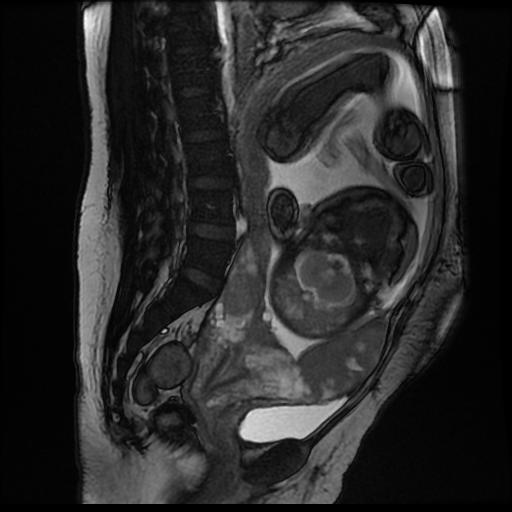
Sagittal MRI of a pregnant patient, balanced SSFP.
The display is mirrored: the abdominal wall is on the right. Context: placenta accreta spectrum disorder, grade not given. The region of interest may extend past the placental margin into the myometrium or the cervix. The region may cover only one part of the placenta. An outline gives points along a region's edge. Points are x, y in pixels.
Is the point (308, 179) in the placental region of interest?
No, it lies outside the region.
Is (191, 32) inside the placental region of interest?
No.
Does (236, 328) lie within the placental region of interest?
Yes.
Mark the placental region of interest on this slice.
Placental region of interest: outline (282, 71) (262, 80) (237, 133) (248, 233) (212, 302) (193, 384) (197, 405) (220, 420) (256, 408) (323, 403) (357, 385) (371, 371) (379, 349) (381, 321) (321, 344) (295, 360) (276, 342) (264, 320) (261, 294) (270, 243) (262, 195) (264, 158) (256, 141).